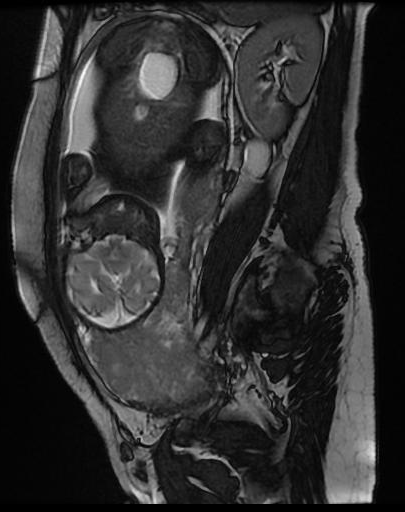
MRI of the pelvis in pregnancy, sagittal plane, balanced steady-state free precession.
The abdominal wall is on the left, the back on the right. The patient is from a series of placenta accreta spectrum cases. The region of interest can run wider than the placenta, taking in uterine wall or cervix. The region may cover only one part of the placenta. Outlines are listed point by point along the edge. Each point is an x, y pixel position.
Region of interest for placenta accreta: outline (222, 171) (217, 215) (192, 311) (193, 331) (212, 367) (213, 392) (203, 403) (173, 408) (123, 401) (93, 370) (86, 353) (86, 335) (92, 329) (101, 335) (125, 332) (154, 314) (168, 292) (177, 254) (179, 203) (206, 177).
Measurements: The region spans about 45% of the picture's height.